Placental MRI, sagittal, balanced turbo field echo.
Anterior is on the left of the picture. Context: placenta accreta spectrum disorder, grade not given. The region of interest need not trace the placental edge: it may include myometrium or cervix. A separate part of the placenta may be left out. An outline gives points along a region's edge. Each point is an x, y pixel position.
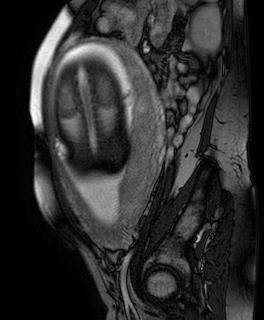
Position of the region of interest for placenta accreta: outline (119, 40) (128, 44) (152, 73) (163, 100) (165, 120) (165, 155) (138, 231) (126, 249) (120, 249) (117, 238) (119, 186) (133, 152) (138, 91) (116, 49).
Measurements: At its thickest the region measures about 15% of its long extent. It takes up about 6% of the picture's area.